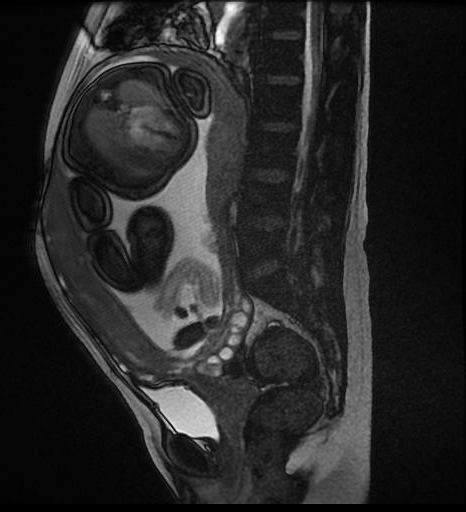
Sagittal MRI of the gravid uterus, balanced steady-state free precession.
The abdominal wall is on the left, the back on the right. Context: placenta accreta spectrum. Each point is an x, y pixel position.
{"maternal vertebral body": "(275, 102) and (261, 198)", "placenta": "(232, 114) and (68, 257)", "amniotic fluid": "(193, 240)", "fetal limb": "(144, 268)", "maternal bladder": "(183, 414)"}